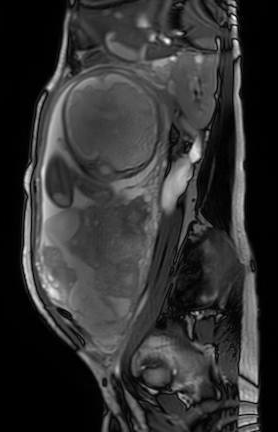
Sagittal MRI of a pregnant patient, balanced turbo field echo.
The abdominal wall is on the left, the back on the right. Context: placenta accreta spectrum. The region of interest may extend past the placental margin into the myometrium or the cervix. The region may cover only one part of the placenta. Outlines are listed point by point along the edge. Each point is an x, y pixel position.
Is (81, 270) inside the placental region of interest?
Yes, it lies within the region.
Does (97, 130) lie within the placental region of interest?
No, it is outside.
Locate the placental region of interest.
Placental region of interest: outline (135, 185) (159, 191) (159, 225) (134, 316) (123, 342) (108, 351) (64, 308) (49, 301) (38, 277) (37, 250) (45, 238) (45, 222) (54, 214) (72, 207) (104, 207).